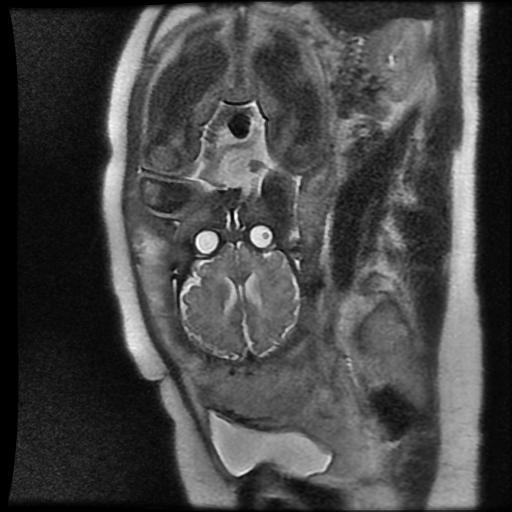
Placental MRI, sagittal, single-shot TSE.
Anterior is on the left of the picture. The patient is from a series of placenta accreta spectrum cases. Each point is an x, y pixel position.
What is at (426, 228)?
Paraspinal muscle.
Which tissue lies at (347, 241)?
Iliopsoas muscle.
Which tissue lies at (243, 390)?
Placenta.
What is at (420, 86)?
Maternal kidney.
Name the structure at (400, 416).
Rectum or sigmoid colon.